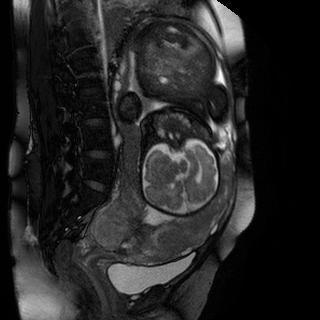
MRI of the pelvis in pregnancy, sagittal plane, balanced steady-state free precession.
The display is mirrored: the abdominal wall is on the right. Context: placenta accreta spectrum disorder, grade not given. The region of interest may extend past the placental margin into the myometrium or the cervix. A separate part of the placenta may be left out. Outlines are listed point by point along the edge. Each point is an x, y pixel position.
Placental region of interest: outline 132,124 119,129 122,145 112,196 95,211 76,250 79,264 89,269 107,269 114,262 149,266 182,256 220,229 233,203 236,172 229,146 222,159 221,191 205,209 166,225 148,226 136,188 138,131.
The region spans about 45% of the picture's height. It takes up about 9% of the picture's area.